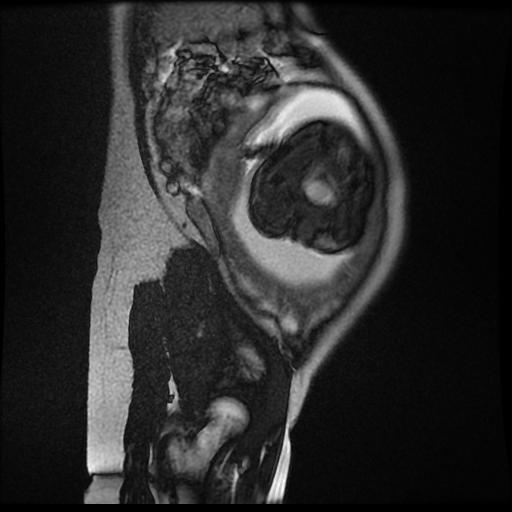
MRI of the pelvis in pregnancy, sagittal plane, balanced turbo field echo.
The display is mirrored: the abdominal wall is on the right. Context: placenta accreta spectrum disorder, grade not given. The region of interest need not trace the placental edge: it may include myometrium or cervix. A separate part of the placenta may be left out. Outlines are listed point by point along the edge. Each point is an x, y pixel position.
The placenta accreta region of interest spans about 50% of the picture's height. It fills about 4% of the picture.
Position of the placenta accreta region of interest: outline (274, 92) (265, 92) (245, 101) (229, 132) (213, 147) (212, 166) (206, 175) (206, 191) (231, 274) (241, 296) (259, 313) (278, 322) (285, 336) (306, 338) (321, 323) (344, 307) (361, 282) (376, 251) (381, 236) (384, 166) (375, 155) (381, 181) (370, 209) (367, 227) (358, 250) (339, 270) (333, 282) (285, 286) (276, 284) (261, 274) (246, 255) (228, 214) (240, 174) (237, 158) (239, 144) (273, 101).